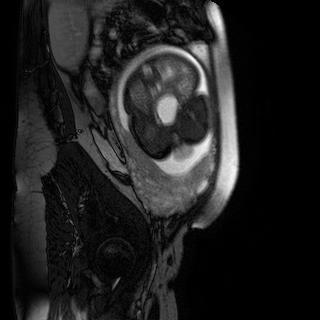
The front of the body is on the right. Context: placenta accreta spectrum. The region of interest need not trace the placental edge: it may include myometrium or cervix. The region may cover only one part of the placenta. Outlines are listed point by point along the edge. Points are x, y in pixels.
MRI of the pelvis in pregnancy, sagittal plane, BTFE (balanced gradient echo).
The placental region of interest spans about 30% of the picture's height. It fills about 4% of the picture.
Placental region of interest: outline (120, 126) (114, 127) (135, 190) (145, 210) (154, 216) (166, 217) (172, 212) (181, 212) (205, 190) (216, 164) (212, 151) (191, 172) (173, 178) (157, 169) (138, 149) (128, 132).